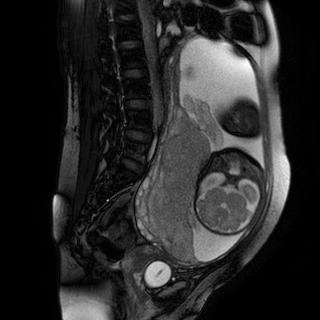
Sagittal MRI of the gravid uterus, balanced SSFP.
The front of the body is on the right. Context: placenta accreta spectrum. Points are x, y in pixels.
Position of the maternal bowel: (211, 21).
Position of the amniotic fluid: (217, 64).
Position of the fetal brain: (249, 190) and (200, 210).
Position of the rectum or sigmoid colon: (119, 235).